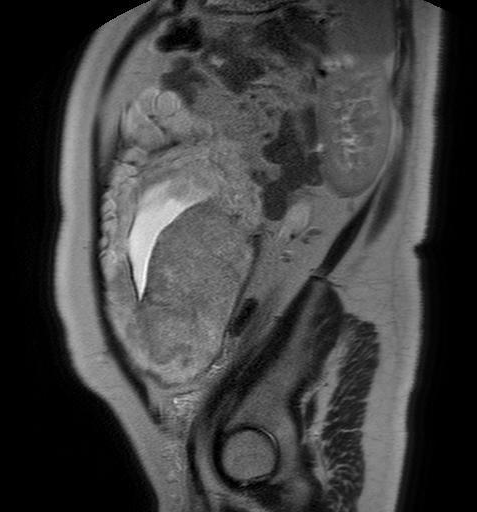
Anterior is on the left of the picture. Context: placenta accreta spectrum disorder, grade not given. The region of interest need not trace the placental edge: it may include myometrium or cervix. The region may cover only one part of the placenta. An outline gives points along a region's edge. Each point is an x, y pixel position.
Placental MRI, sagittal, single-shot TSE.
Region of interest for placenta accreta: outline (232, 193) (257, 198) (260, 242) (215, 361) (193, 384) (161, 386) (121, 346) (107, 294) (110, 253) (125, 241) (138, 299) (155, 244) (170, 224) (184, 210).
- The region takes up about 8% of the picture's area.
- At its thickest the region measures about 45% of its long extent.